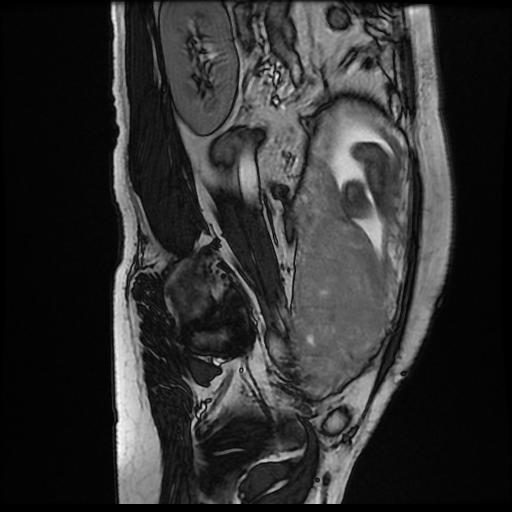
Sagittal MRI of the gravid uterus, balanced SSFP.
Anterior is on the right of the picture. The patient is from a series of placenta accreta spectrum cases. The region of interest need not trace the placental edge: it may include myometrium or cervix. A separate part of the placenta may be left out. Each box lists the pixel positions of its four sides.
Position of the placental region of interest: box left=291, top=155, right=385, bottom=388.
- The region is at most about 40% as thick as it is long.